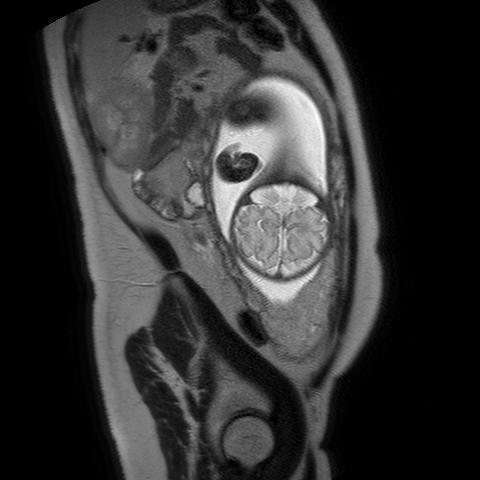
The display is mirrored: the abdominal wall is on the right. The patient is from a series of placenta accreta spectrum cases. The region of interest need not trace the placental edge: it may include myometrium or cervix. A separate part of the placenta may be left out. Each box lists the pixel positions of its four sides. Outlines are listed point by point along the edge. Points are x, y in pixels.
MRI of the pelvis in pregnancy, sagittal plane, single-shot TSE, slices from one side toward the other.
Image 1: region of interest for placenta accreta, outline (342, 242) (327, 255) (314, 281) (301, 286) (294, 300) (284, 306) (268, 305) (259, 293) (239, 284) (246, 302) (285, 359) (297, 358) (316, 343) (330, 321) (339, 290).
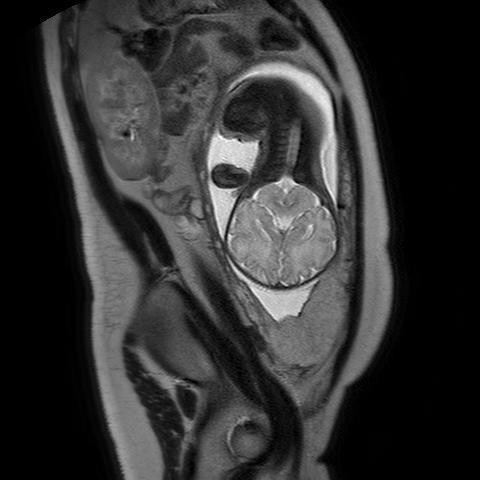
Image 2: region of interest, outline (342, 217) (345, 237) (335, 261) (311, 291) (299, 316) (278, 322) (241, 286) (234, 287) (246, 314) (260, 328) (276, 367) (287, 375) (306, 375) (323, 365) (347, 322) (350, 264).
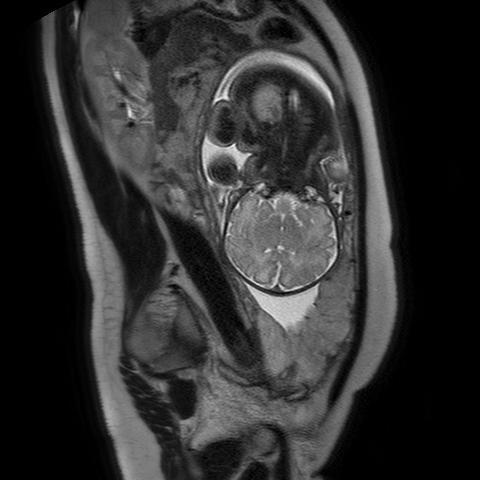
Image 3: region of interest, outline (353, 236) (342, 247) (336, 269) (321, 283) (310, 315) (294, 332) (285, 333) (273, 317) (250, 305) (261, 322) (262, 356) (274, 396) (313, 386) (330, 370) (344, 343) (357, 305).
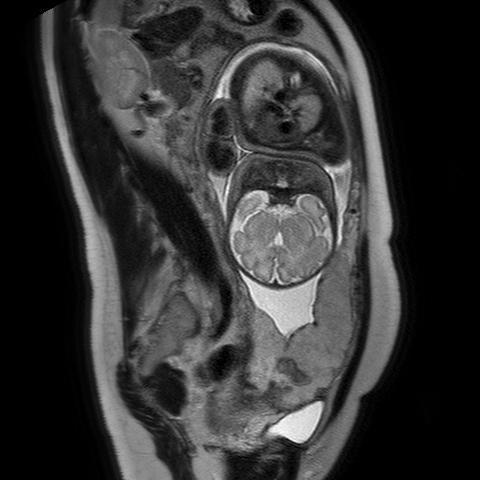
Image 4: region of interest, outline (347, 250) (333, 259) (318, 288) (315, 323) (298, 331) (288, 346) (269, 316) (242, 305) (253, 342) (239, 376) (215, 396) (213, 431) (231, 434) (258, 413) (291, 410) (329, 386) (347, 356) (360, 306) (357, 258).
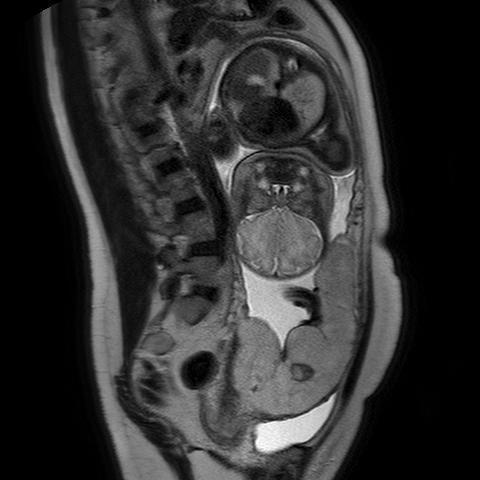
Image 5: region of interest, outline (345, 236) (329, 244) (316, 273) (319, 326) (290, 331) (283, 357) (265, 322) (245, 316) (225, 327) (217, 343) (221, 373) (204, 396) (204, 413) (216, 433) (228, 437) (254, 420) (302, 412) (346, 371) (363, 318) (364, 253).
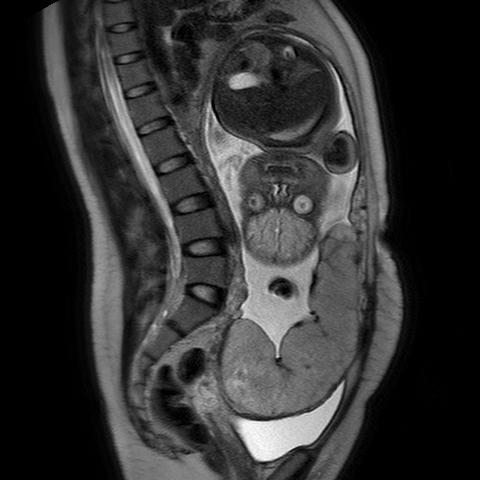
Image 6: region of interest, outline (352, 225) (331, 228) (325, 236) (309, 299) (318, 318) (286, 335) (278, 361) (274, 342) (249, 321) (216, 325) (207, 341) (208, 371) (198, 383) (198, 405) (269, 420) (306, 411) (330, 394) (358, 350) (367, 317) (366, 236).
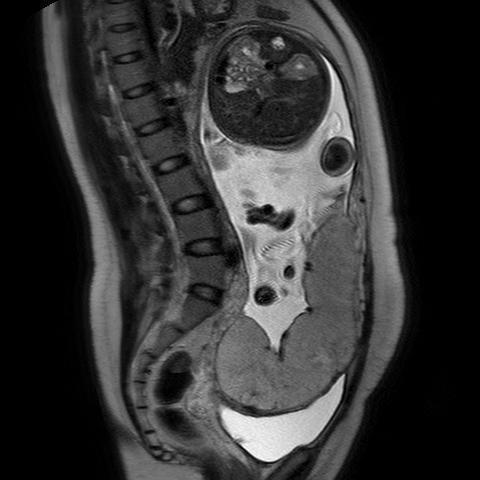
Image 7: region of interest, outline (345, 216) (331, 218) (311, 236) (311, 266) (303, 285) (313, 309) (284, 335) (282, 357) (269, 350) (248, 318) (221, 318) (200, 366) (203, 391) (236, 410) (280, 414) (304, 406) (339, 378) (364, 333) (367, 254).
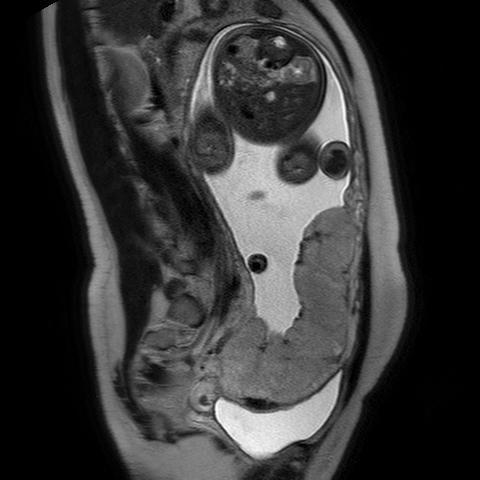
Image 8: region of interest, outline (337, 206) (306, 228) (296, 267) (303, 314) (286, 339) (270, 334) (265, 340) (246, 278) (197, 363) (219, 394) (255, 409) (295, 403) (319, 391) (347, 362) (360, 302) (362, 243) (356, 215).
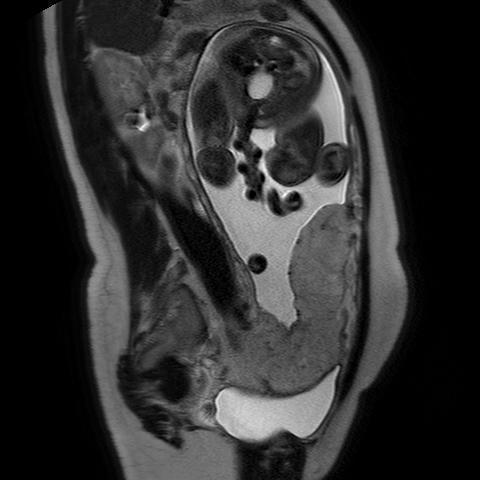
Image 9: region of interest, outline (347, 204) (321, 207) (299, 233) (290, 267) (298, 319) (290, 330) (260, 312) (236, 345) (236, 378) (245, 389) (278, 395) (303, 391) (350, 351) (359, 256) (358, 226).
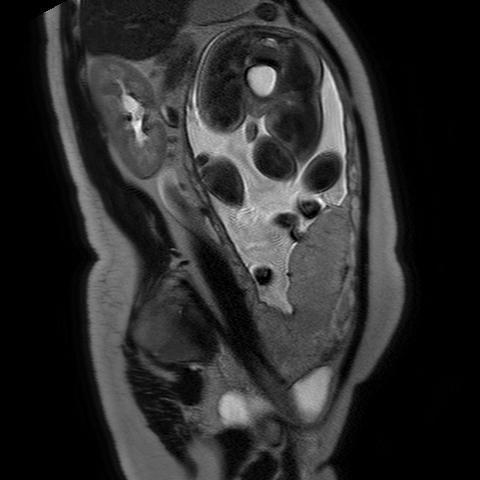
Image 10: region of interest, box left=256, top=206, right=358, bottom=376.
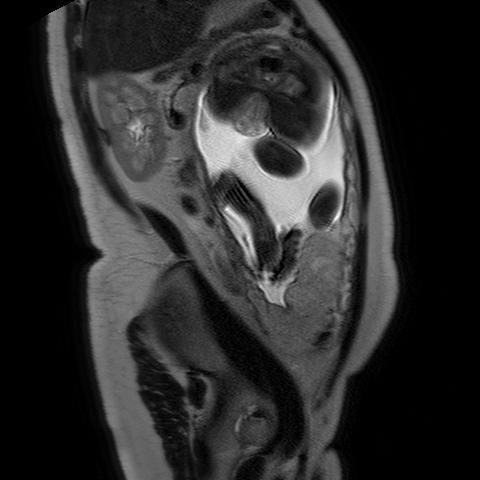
Image 11: region of interest, outline (338, 224) (307, 241) (298, 279) (285, 293) (286, 307) (270, 304) (256, 285) (249, 289) (249, 306) (267, 339) (286, 354) (323, 351) (336, 343) (343, 326) (354, 260).